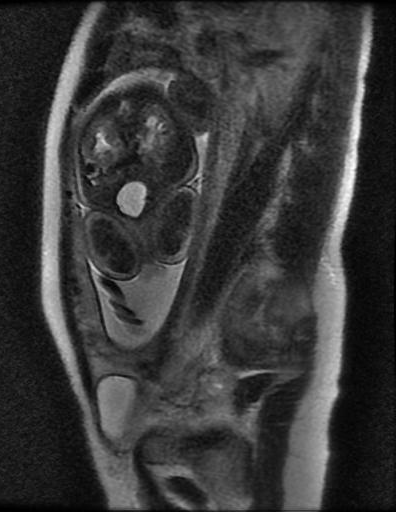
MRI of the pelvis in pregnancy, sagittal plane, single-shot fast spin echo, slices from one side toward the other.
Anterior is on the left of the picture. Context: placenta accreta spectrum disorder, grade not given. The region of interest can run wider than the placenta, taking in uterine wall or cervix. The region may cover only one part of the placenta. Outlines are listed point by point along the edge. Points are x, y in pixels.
Image 1: region of interest for placenta accreta, outline (75, 126) (72, 144) (75, 187) (89, 273) (105, 333) (122, 351) (132, 351) (140, 350) (166, 331) (153, 357) (142, 369) (135, 372) (109, 367) (87, 353) (77, 336) (67, 284) (65, 257) (66, 148) (67, 139).
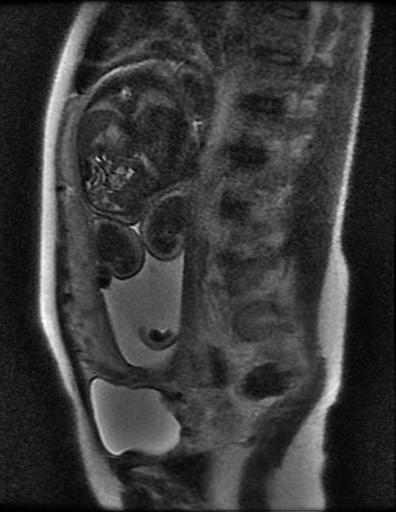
Image 2: region of interest, outline (81, 93) (76, 117) (78, 182) (111, 334) (120, 353) (134, 366) (152, 371) (172, 369) (180, 395) (161, 387) (107, 378) (87, 364) (74, 342) (64, 306) (56, 140) (66, 111).
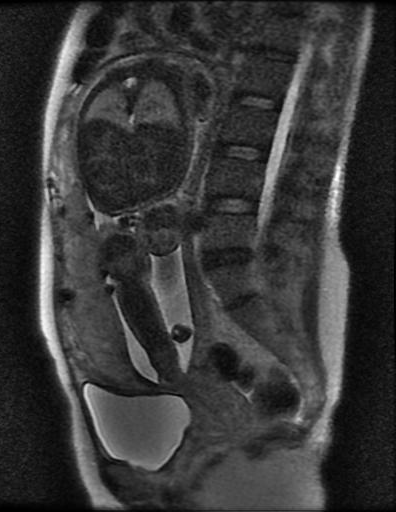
Image 3: region of interest, outline (72, 94) (71, 145) (77, 174) (103, 283) (121, 325) (127, 354) (138, 374) (180, 389) (179, 394) (139, 392) (92, 378) (70, 354) (55, 297) (59, 260) (49, 195) (49, 157) (64, 97).
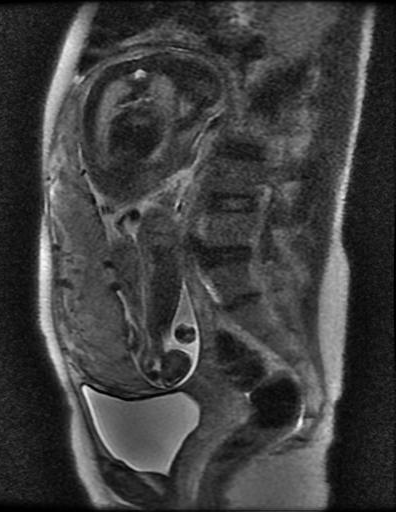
Image 4: region of interest, outline (73, 93) (79, 108) (75, 145) (104, 234) (111, 281) (123, 309) (127, 347) (134, 363) (150, 384) (164, 391) (187, 383) (205, 357) (240, 390) (242, 416) (230, 418) (215, 412) (180, 390) (135, 399) (122, 397) (89, 377) (68, 353) (56, 329) (46, 180) (58, 121).
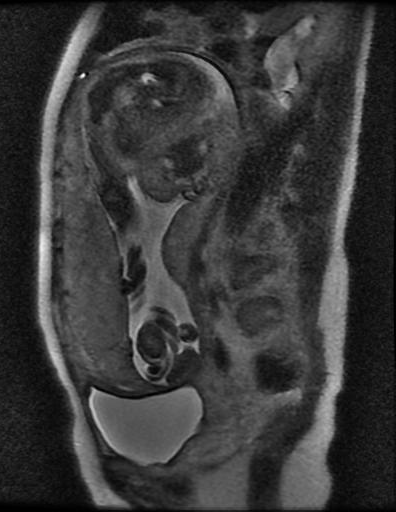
Image 5: region of interest, outline (75, 89) (96, 192) (118, 248) (129, 353) (142, 375) (167, 388) (160, 391) (124, 398) (89, 384) (70, 364) (58, 335) (51, 305) (55, 158) (61, 117).
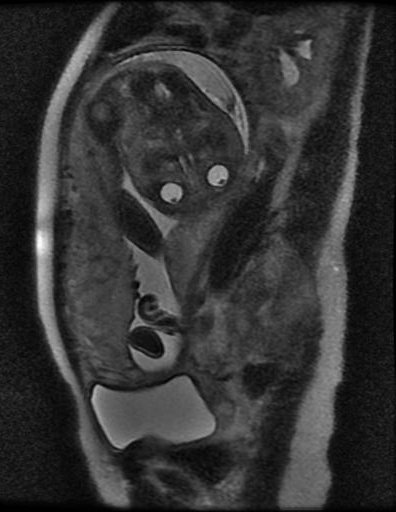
Image 6: region of interest, outline (93, 79) (84, 103) (85, 126) (117, 165) (120, 224) (133, 269) (131, 328) (124, 335) (129, 355) (142, 371) (175, 370) (179, 374) (160, 384) (116, 387) (96, 377) (80, 349) (68, 311) (63, 270) (67, 136) (72, 114).
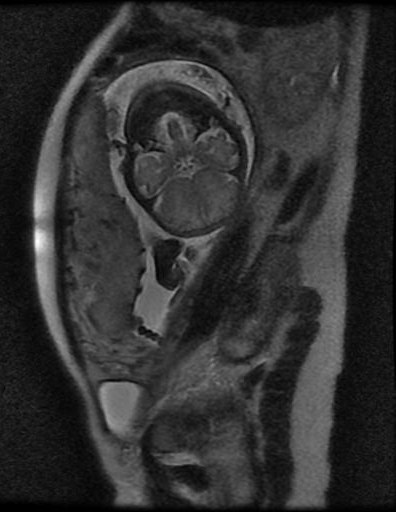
Image 7: region of interest, outline (100, 90) (107, 171) (140, 248) (131, 322) (160, 343) (143, 380) (113, 377) (93, 359) (70, 305) (63, 195) (70, 146).
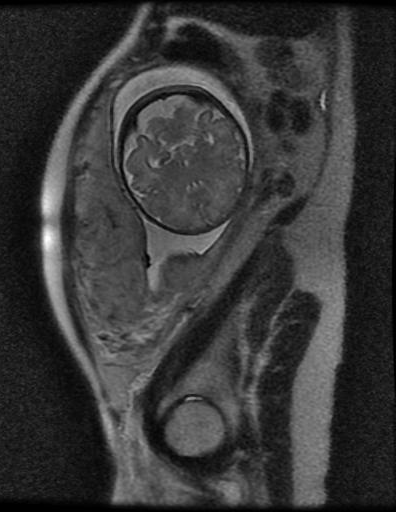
Image 8: region of interest, outline (114, 87) (105, 105) (106, 145) (111, 171) (142, 229) (145, 290) (159, 292) (175, 256) (206, 252) (174, 321) (151, 349) (126, 363) (99, 356) (84, 332) (72, 269) (78, 148).
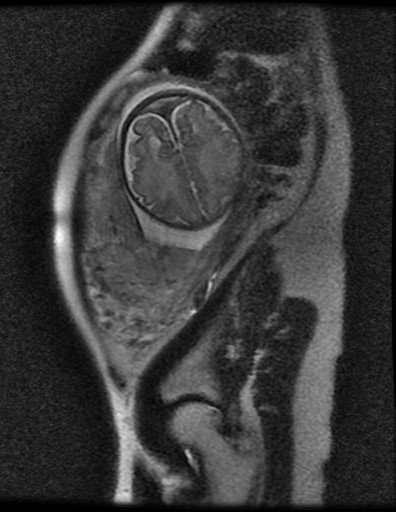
Image 9: region of interest, outline (120, 114) (113, 153) (140, 238) (203, 251) (224, 233) (183, 319) (155, 342) (117, 341) (89, 318) (82, 261) (88, 156).
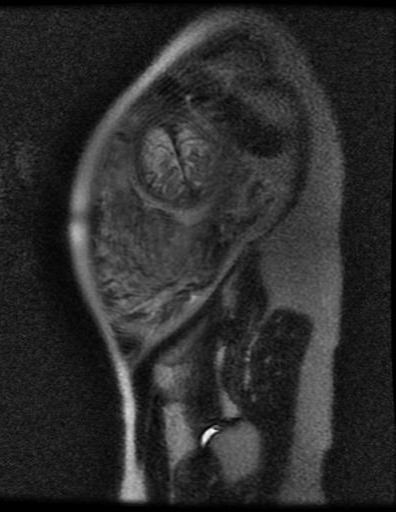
Image 10: region of interest, outline (112, 141) (145, 210) (168, 212) (177, 225) (211, 220) (216, 227) (204, 260) (208, 279) (171, 313) (149, 321) (114, 311) (99, 268) (96, 210).